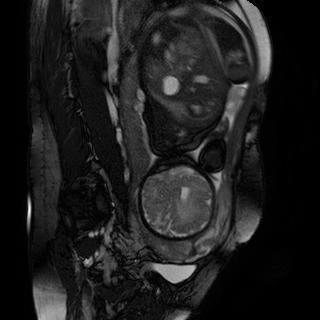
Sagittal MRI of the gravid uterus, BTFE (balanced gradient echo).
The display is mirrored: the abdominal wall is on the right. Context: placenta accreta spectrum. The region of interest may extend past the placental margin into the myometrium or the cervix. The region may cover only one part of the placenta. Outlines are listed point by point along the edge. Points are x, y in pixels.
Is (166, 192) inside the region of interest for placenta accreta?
No, it lies outside the region.
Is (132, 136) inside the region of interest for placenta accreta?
Yes.
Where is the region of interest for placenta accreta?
Region of interest for placenta accreta: outline 134,52 125,68 121,101 123,146 132,169 129,209 135,247 145,256 164,261 195,261 212,251 227,235 229,191 224,182 216,198 212,222 200,235 174,243 157,238 145,229 136,209 136,188 149,159 139,125.